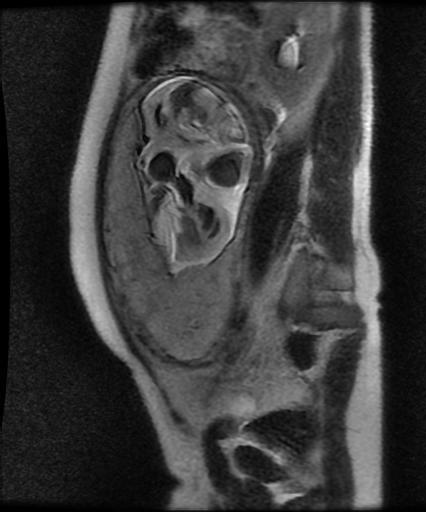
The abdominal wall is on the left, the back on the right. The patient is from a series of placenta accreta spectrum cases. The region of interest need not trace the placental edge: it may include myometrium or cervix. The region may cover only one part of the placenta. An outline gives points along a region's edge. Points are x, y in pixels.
Placental MRI, sagittal, single-shot turbo spin echo.
- At its thickest the placental region of interest measures about 35% of its long extent.
- It takes up about 7% of the picture's area.
Placental region of interest: outline (132, 108) (135, 181) (160, 265) (186, 273) (219, 261) (235, 241) (242, 244) (227, 334) (209, 362) (162, 357) (138, 332) (105, 266) (104, 190) (113, 145).